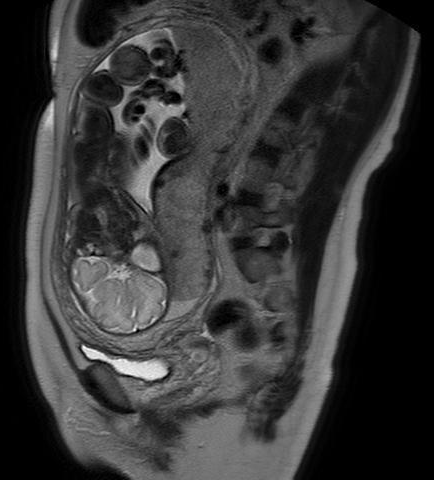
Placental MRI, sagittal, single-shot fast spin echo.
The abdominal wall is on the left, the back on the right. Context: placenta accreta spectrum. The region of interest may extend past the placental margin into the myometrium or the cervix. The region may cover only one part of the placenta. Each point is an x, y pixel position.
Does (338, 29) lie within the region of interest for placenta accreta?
No, it is outside.
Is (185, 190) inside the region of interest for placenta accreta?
Yes.
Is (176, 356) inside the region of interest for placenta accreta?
No.